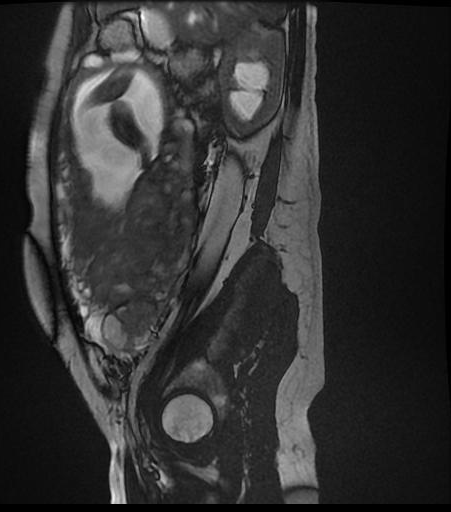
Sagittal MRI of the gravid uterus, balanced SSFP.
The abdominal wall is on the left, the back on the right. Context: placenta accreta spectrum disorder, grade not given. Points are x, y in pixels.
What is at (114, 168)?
Amniotic fluid.
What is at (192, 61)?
Maternal bowel.
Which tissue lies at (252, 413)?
Gluteal muscle.
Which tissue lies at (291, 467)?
Subcutaneous fat.